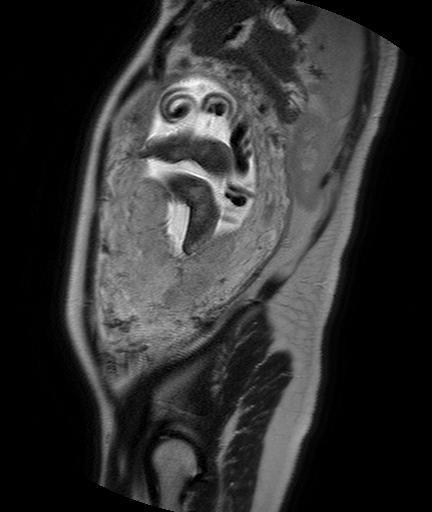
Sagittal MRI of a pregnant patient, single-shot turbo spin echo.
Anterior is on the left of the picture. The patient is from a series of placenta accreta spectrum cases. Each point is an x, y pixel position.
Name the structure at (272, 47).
Maternal bowel.
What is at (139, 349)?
Placenta.
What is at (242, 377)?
Gluteal muscle.
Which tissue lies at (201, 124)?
Amniotic fluid.
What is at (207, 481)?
Hip bone.